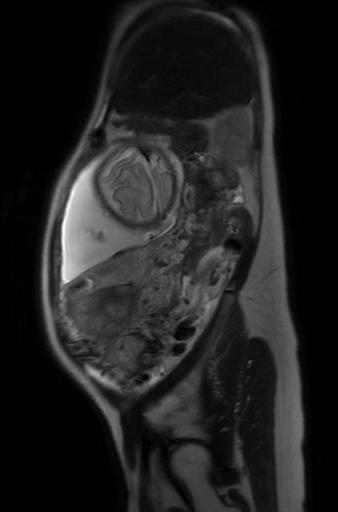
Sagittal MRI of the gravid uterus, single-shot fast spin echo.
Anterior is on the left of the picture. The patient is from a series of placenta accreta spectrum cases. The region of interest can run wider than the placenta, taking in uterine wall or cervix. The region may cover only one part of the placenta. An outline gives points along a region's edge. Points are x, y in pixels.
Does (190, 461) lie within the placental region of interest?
No, it lies outside the region.
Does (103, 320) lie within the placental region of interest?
Yes.
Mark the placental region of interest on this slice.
Placental region of interest: outline 188,217 196,239 156,368 146,380 124,384 86,366 61,324 60,292 96,264.